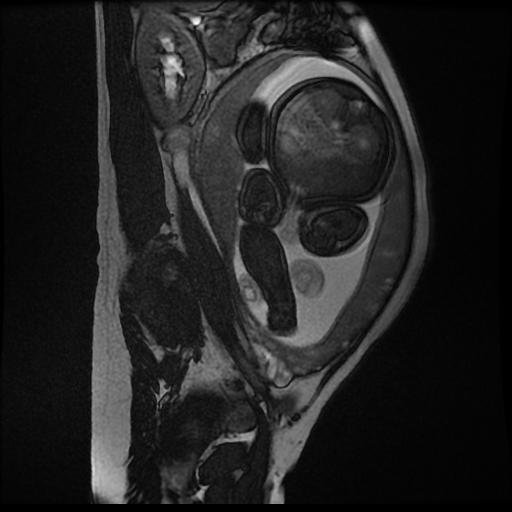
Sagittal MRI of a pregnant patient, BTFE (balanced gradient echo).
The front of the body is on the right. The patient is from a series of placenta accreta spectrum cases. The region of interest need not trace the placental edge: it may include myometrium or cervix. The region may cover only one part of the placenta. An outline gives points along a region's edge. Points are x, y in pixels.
Position of the placental region of interest: outline 279,51 242,69 217,91 195,130 191,173 220,241 244,337 262,375 281,387 296,375 318,369 338,354 361,332 393,292 404,259 409,203 407,163 401,144 360,286 345,309 317,345 283,347 264,334 241,298 232,267 235,213 242,171 236,135 237,120 248,100 291,56.
From top to bottom the region covers roughly 65% of the picture.